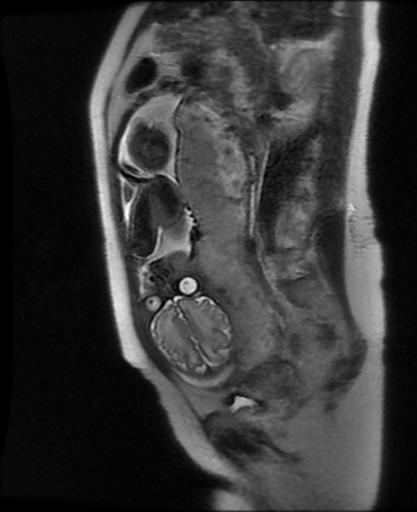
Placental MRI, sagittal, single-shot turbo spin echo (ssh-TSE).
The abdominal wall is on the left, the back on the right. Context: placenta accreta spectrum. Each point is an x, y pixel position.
Position of the maternal bowel: (195, 32) and (259, 72).
Position of the placenta: (234, 172).
Position of the subcutaneous fat: (360, 410).
Position of the pubic bone: (236, 443).